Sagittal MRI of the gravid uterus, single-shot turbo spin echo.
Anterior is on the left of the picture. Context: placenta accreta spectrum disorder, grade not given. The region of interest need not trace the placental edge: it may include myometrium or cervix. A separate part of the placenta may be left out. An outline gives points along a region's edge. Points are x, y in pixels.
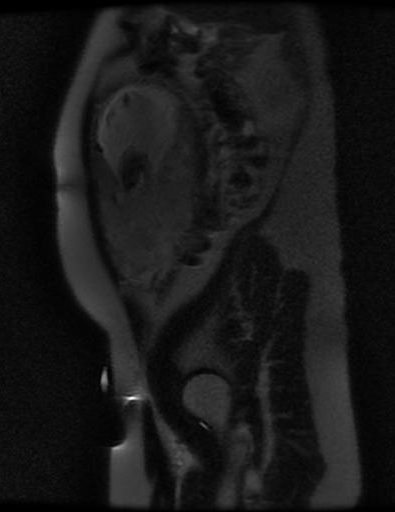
The placenta accreta region of interest takes up about 5% of the picture's area. It spans about 35% of the picture's height.
Placenta accreta region of interest: outline 184,114 192,119 203,164 198,218 176,277 161,290 142,290 121,283 112,268 91,171 95,145 111,171 117,200 131,208 158,190.